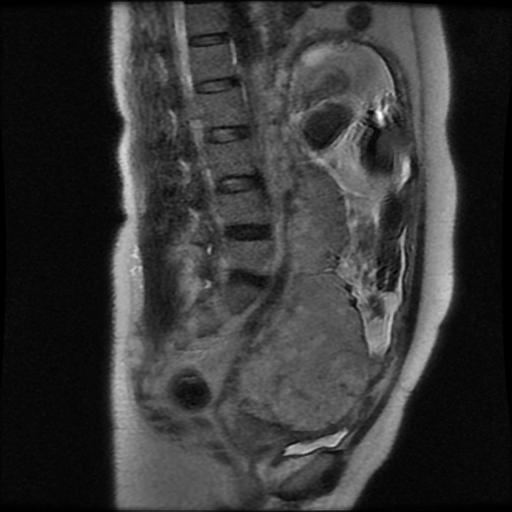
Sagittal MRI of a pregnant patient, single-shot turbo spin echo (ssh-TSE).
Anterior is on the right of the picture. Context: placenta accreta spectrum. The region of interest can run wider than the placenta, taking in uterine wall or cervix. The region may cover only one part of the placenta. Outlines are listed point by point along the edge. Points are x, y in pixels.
Position of the placenta accreta region of interest: outline (304, 162) (293, 162) (291, 261) (282, 297) (242, 358) (222, 410) (247, 453) (341, 428) (382, 371) (383, 362) (365, 349) (355, 301) (332, 271) (344, 241) (344, 200) (330, 170).
The region takes up about 9% of the picture's area. From top to bottom the region covers roughly 55% of the picture.